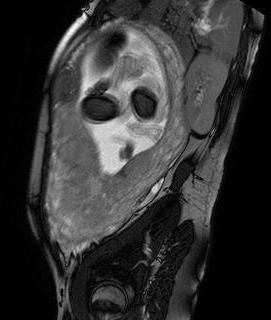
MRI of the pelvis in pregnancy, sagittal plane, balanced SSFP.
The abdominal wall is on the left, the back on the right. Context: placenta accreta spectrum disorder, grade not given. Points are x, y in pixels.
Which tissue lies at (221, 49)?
Maternal liver.
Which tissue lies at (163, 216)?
Iliopsoas muscle.
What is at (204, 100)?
Maternal kidney.
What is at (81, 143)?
Placenta.
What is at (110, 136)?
Amniotic fluid.